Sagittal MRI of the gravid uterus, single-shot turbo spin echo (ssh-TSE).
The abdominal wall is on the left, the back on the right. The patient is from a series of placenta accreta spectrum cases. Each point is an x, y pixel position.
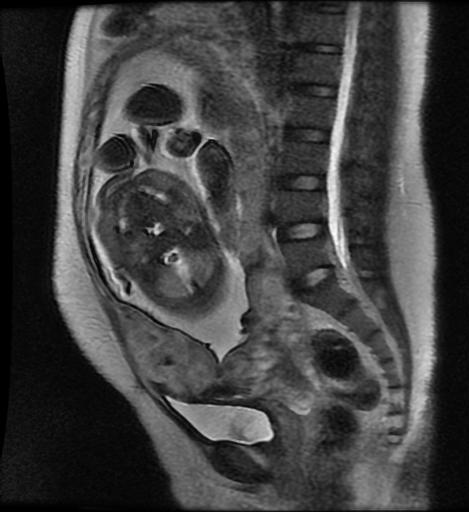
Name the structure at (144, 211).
Fetal trunk.
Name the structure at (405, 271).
Subcutaneous fat.
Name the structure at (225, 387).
Cervix.
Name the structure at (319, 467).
Rectum or sigmoid colon.
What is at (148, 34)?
Maternal bowel.